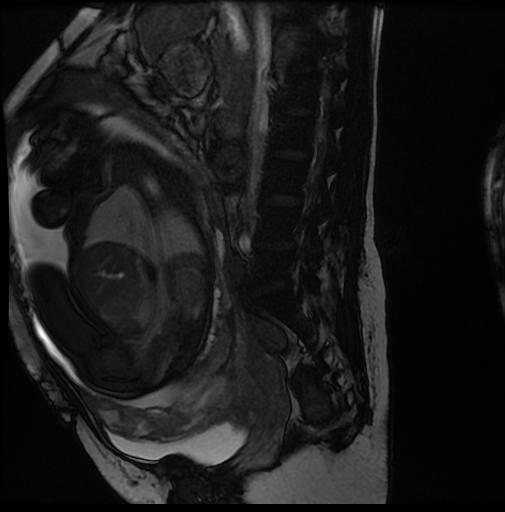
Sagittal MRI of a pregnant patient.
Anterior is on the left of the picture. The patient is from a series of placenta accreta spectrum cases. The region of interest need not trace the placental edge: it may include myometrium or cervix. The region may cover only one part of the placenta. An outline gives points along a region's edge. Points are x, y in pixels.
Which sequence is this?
Balanced turbo field echo.
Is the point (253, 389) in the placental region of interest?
Yes, it lies within the region.
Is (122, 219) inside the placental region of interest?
No, it lies outside the region.
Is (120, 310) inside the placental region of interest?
No, it lies outside the region.
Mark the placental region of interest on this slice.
Placental region of interest: outline (224, 288) (255, 343) (284, 370) (290, 399) (283, 421) (235, 429) (224, 420) (184, 440) (137, 442) (90, 417) (78, 389) (142, 409) (180, 395) (211, 344).